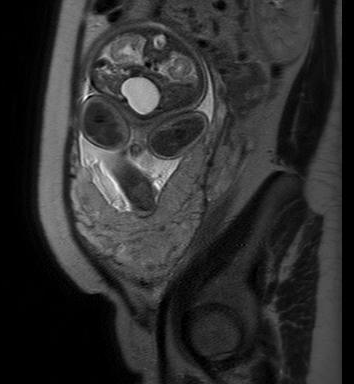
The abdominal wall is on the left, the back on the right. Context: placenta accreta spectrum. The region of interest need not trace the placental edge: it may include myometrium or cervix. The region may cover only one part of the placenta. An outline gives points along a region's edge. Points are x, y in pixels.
Placental MRI, sagittal, single-shot turbo spin echo.
Position of the placenta accreta region of interest: outline 212,135 217,142 204,207 189,242 167,272 151,281 129,277 79,236 69,190 77,166 86,167 89,180 112,209 147,218 158,208 179,163.
The region spans about 40% of the picture's height. It takes up about 7% of the picture's area.